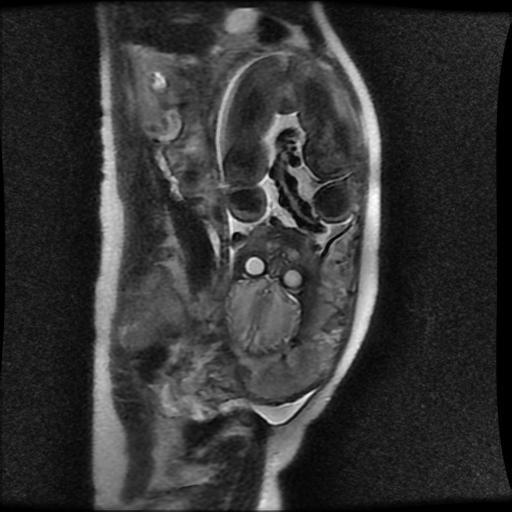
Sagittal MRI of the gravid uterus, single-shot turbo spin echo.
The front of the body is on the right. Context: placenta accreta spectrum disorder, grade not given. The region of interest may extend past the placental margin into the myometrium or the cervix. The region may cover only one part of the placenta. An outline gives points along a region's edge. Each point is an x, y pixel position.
Measurements: The placental region of interest fills about 5% of the picture.
Position of the placental region of interest: outline (359, 217) (332, 242) (305, 327) (288, 348) (257, 367) (244, 366) (231, 349) (222, 325) (222, 276) (228, 252) (216, 285) (194, 303) (190, 332) (176, 345) (164, 368) (166, 386) (186, 400) (223, 401) (239, 395) (275, 403) (292, 401) (319, 384) (334, 365) (354, 290).